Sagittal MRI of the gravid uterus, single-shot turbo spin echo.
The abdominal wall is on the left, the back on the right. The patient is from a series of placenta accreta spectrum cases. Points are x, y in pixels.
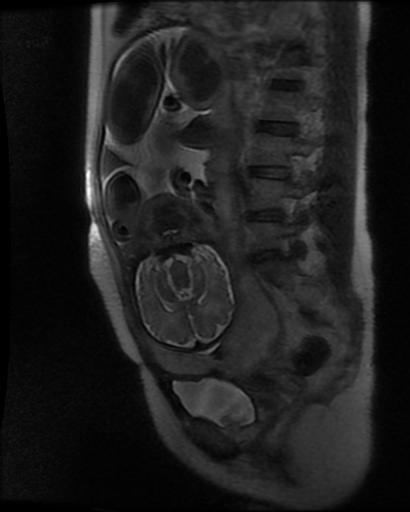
Fetal limb: (143, 79).
Amniotic fluid: (143, 156).
Maternal vertebral body: (272, 193).
Rectum or sigmoid colon: (314, 353).
Cervix: (263, 381).
Pubic bone: (207, 438).